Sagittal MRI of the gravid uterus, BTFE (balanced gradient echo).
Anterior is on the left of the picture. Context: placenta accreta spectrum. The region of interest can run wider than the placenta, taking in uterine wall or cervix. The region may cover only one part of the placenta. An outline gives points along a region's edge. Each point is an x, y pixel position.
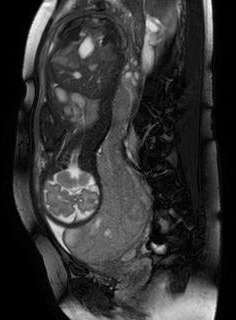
- The placenta accreta region of interest spans about 65% of the picture's height.
Placenta accreta region of interest: outline (133, 52) (137, 90) (123, 155) (147, 183) (151, 227) (137, 256) (125, 264) (94, 265) (73, 253) (62, 237) (65, 230) (86, 225) (100, 213) (103, 181) (98, 151) (109, 135) (122, 72).